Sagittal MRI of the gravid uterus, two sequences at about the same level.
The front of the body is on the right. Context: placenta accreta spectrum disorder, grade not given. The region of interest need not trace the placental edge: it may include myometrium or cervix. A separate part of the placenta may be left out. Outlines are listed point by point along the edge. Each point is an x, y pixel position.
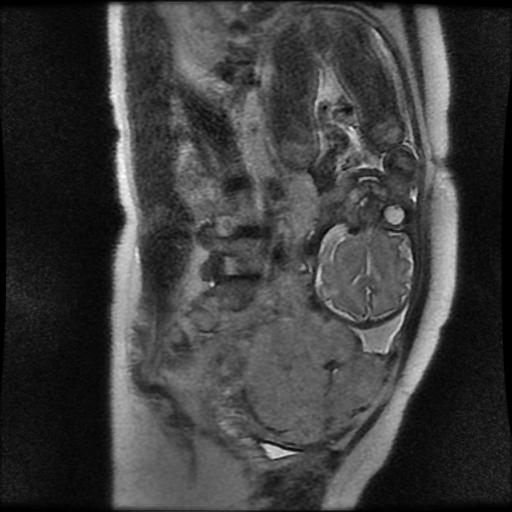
Image 1, single-shot turbo spin echo (ssh-TSE): region of interest for placenta accreta, outline 299,171 290,187 289,239 275,276 242,322 228,330 214,376 251,434 311,448 357,421 392,356 359,351 357,338 319,314 309,297 299,276 300,256 318,197.
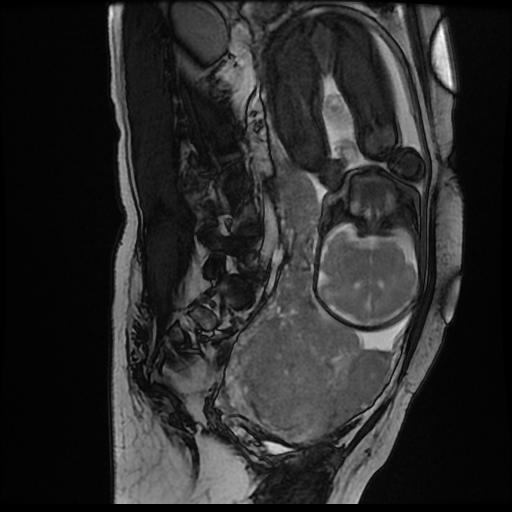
Image 2, balanced turbo field echo: region of interest, outline 280,154 272,155 285,213 285,266 264,307 237,337 229,359 229,401 236,415 269,436 303,444 369,408 391,376 393,357 391,349 364,347 311,305 314,189.